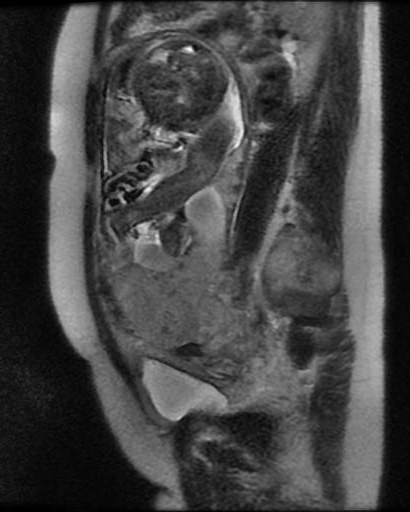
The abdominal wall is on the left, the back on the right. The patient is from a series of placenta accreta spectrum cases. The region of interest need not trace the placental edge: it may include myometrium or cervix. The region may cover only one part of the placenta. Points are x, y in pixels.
MRI of the pelvis in pregnancy, sagittal plane, single-shot turbo spin echo.
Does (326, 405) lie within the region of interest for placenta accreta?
No, it is outside.
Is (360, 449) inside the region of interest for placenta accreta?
No, it lies outside the region.
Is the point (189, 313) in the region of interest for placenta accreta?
Yes.